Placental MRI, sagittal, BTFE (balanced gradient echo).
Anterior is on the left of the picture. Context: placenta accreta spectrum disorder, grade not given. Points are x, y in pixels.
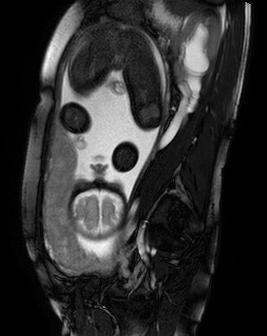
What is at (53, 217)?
Placenta.
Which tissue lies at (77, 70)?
Fetal limb.
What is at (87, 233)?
Fetal brain.
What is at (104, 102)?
Amniotic fluid.
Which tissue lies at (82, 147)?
Umbilical cord.